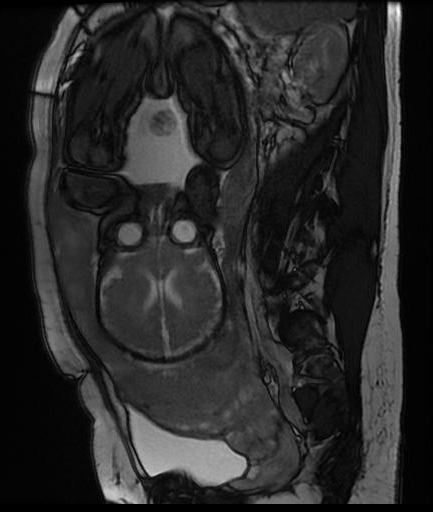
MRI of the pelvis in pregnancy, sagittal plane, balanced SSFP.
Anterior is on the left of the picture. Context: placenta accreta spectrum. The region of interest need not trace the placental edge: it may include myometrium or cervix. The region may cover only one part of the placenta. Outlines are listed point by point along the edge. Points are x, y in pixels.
The placental region of interest spans about 50% of the picture's height.
Placental region of interest: outline 236,167 250,171 234,250 261,390 255,408 236,427 220,434 179,434 140,411 114,386 96,350 69,316 57,277 55,201 83,216 88,233 89,289 98,329 119,355 131,361 148,369 175,367 211,350 228,315 226,223.